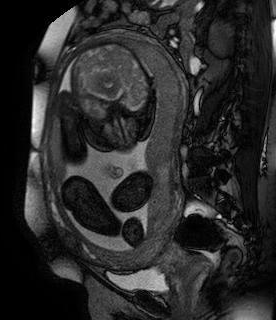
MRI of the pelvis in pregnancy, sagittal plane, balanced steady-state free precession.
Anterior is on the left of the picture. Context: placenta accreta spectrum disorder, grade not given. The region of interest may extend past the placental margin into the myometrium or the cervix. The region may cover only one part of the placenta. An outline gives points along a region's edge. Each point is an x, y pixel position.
Placenta accreta region of interest: outline (122, 29) (143, 33) (157, 40) (170, 53) (187, 81) (186, 109) (178, 147) (183, 209) (171, 236) (177, 245) (188, 252) (184, 263) (177, 270) (165, 269) (157, 263) (134, 271) (111, 268) (86, 244) (113, 252) (132, 251) (144, 240) (149, 230) (148, 205) (156, 184) (147, 158) (147, 146) (156, 122) (156, 79) (148, 63) (132, 46) (123, 40) (106, 42) (108, 33).
The region takes up about 10% of the picture's area.